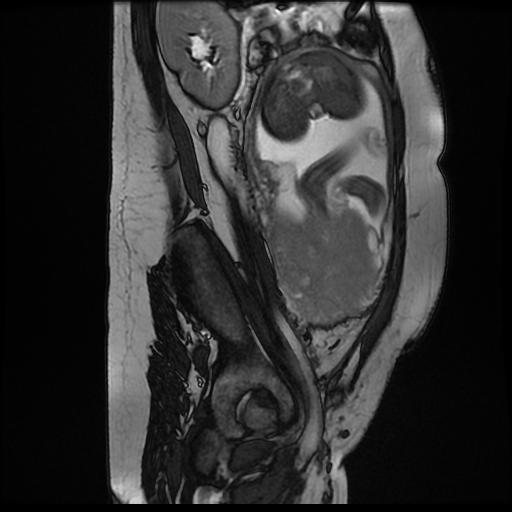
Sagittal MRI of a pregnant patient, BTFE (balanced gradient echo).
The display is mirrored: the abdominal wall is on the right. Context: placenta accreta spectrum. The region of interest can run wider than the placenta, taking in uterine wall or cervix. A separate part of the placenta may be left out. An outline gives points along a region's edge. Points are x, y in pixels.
Placenta accreta region of interest: outline 264,157 245,161 297,322 331,328 375,307 390,262 390,203 380,240 360,217 344,211 337,190 326,216 314,211 296,185 292,162.
Measurements: The region spans about 35% of the picture's height. It takes up about 5% of the picture's area.